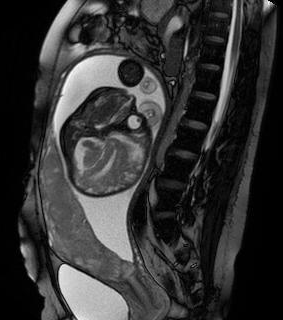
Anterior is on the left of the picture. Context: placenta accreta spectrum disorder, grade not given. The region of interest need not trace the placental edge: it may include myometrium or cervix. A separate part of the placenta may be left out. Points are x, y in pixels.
Sagittal MRI of a pregnant patient.
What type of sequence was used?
Balanced SSFP.
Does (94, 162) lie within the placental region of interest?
No, it lies outside the region.
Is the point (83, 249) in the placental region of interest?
Yes.
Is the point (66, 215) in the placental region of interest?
Yes.